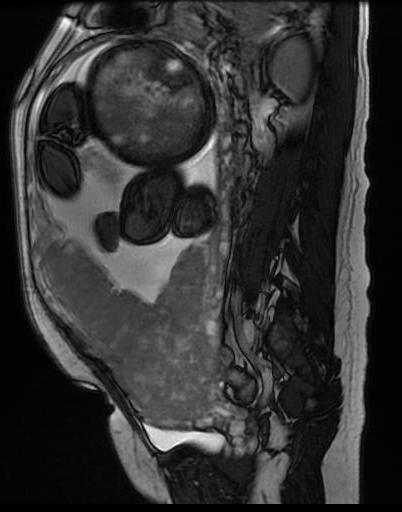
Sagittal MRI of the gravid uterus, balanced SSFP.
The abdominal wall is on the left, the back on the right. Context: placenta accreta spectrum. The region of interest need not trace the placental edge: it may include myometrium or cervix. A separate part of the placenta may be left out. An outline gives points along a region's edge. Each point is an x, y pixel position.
Position of the placenta accreta region of interest: outline 225,224 230,253 217,359 224,391 246,418 233,435 217,427 156,427 141,420 109,369 85,351 43,297 36,266 59,239 75,243 98,261 110,283 154,307 183,251.
Measurements: From top to bottom the region covers roughly 40% of the picture.